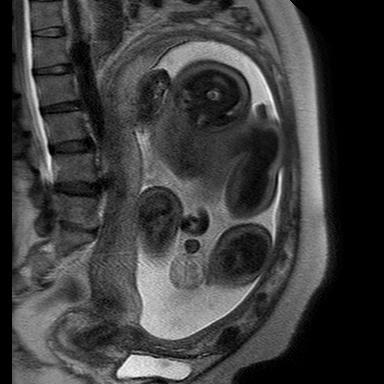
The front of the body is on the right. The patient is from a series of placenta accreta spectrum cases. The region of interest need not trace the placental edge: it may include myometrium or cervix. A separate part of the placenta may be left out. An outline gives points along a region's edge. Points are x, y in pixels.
Placental MRI, sagittal, single-shot TSE.
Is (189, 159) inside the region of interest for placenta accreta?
No, it lies outside the region.
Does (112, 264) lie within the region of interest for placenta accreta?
Yes.
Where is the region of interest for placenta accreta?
Region of interest for placenta accreta: outline (179, 22) (159, 23) (138, 36) (100, 81) (108, 200) (104, 229) (90, 261) (91, 301) (64, 313) (49, 337) (51, 352) (67, 364) (93, 365) (136, 338) (140, 295) (133, 280) (135, 245) (130, 229) (140, 160) (129, 119) (130, 98) (138, 74) (161, 53) (201, 39) (200, 30).